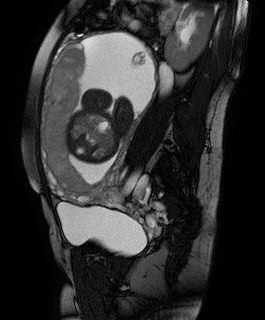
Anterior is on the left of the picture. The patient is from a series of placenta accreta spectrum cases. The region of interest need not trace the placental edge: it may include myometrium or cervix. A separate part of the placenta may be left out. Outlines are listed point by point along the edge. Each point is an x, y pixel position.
Sagittal MRI of the gravid uterus, BTFE (balanced gradient echo).
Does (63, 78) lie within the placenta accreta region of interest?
Yes, it is inside.
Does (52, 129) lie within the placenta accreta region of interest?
Yes, it lies within the region.
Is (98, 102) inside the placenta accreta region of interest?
No.
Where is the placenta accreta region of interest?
Placenta accreta region of interest: outline (68, 43) (83, 49) (82, 70) (75, 78) (78, 97) (64, 135) (66, 158) (81, 178) (90, 184) (98, 183) (133, 131) (119, 172) (125, 203) (118, 208) (83, 206) (53, 193) (42, 164) (39, 122) (44, 89) (52, 59).